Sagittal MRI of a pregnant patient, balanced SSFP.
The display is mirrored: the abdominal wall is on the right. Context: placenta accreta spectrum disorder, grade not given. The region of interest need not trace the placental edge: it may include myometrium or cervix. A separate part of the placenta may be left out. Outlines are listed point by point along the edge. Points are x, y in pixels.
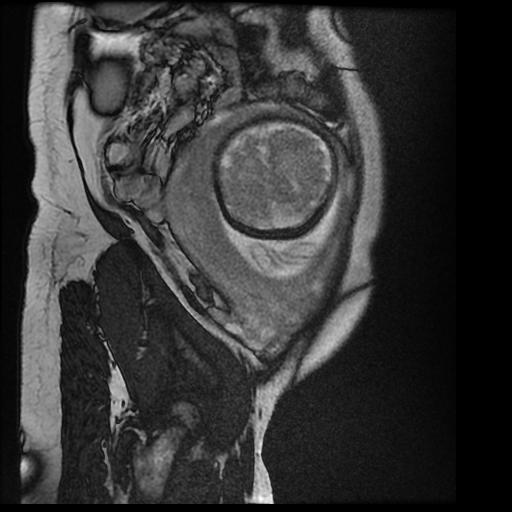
The placenta accreta region of interest takes up about 6% of the picture's area.
{"placenta accreta region of interest": "outline 276,103 231,107 206,121 173,167 167,211 190,261 234,307 223,321 226,329 245,342 256,357 267,361 285,349 318,312 340,243 340,227 309,273 291,280 265,280 238,258 218,226 210,177 213,152 227,129 256,113 312,118 295,107"}